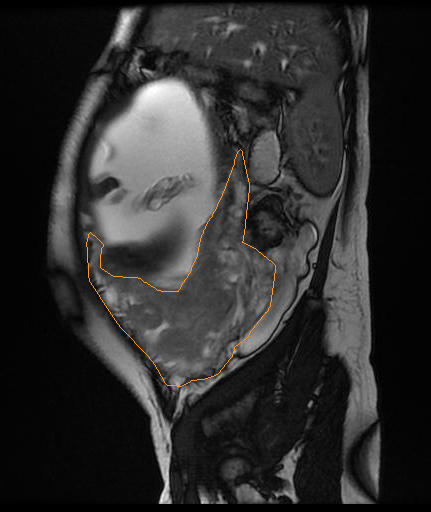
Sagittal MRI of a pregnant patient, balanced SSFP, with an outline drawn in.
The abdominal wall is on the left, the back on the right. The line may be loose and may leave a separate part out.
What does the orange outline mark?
The placenta accreta region of interest. It fills about 8% of the picture. From top to bottom the region covers roughly 45% of the picture.